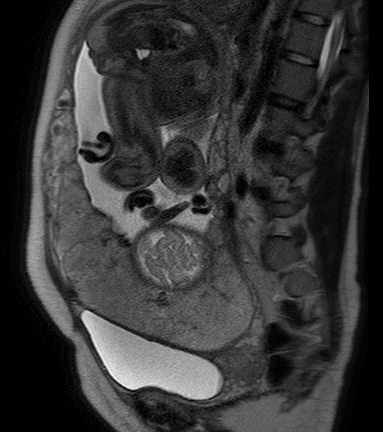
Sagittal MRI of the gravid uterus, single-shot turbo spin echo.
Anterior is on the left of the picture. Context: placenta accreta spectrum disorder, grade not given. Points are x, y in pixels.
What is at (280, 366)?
Rectum or sigmoid colon.
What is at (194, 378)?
Maternal bladder.
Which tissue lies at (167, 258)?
Fetal brain.
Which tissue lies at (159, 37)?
Fetal trunk.